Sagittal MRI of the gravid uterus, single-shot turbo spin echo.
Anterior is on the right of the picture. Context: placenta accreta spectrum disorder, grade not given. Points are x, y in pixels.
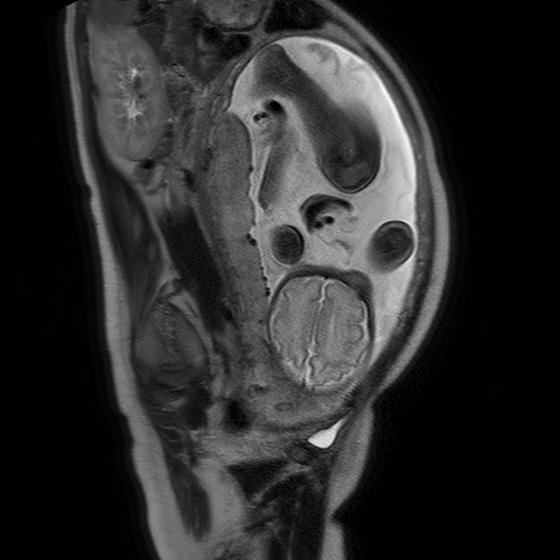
Position of the amniotic fluid: (357, 80) and (391, 288).
Position of the maternal kidney: (164, 150).
Position of the paraspinal muscle: (139, 258).
Position of the placenta: (248, 266).
Position of the fetal brain: (291, 333).